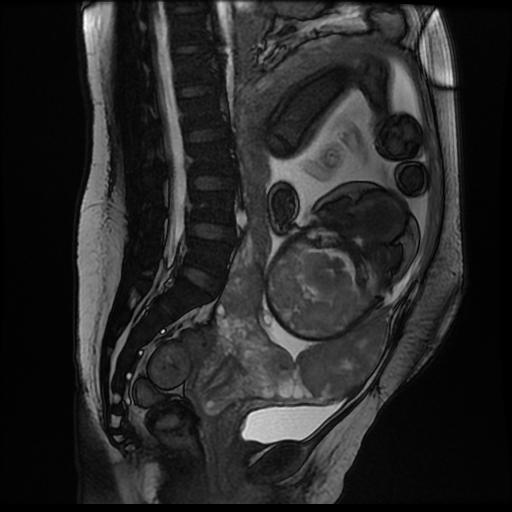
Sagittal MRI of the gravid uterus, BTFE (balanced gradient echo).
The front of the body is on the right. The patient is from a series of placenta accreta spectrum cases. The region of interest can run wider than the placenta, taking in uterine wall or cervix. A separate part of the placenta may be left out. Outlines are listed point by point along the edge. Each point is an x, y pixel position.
Placenta accreta region of interest: outline (274, 68) (242, 95) (238, 135) (248, 228) (215, 308) (215, 332) (191, 384) (200, 407) (217, 420) (241, 421) (259, 409) (301, 403) (316, 406) (338, 400) (378, 362) (388, 334) (391, 309) (346, 335) (306, 349) (291, 361) (270, 341) (258, 318) (269, 246) (263, 212) (266, 122) (282, 88).
The region fills about 8% of the picture. From top to bottom the region covers roughly 70% of the picture.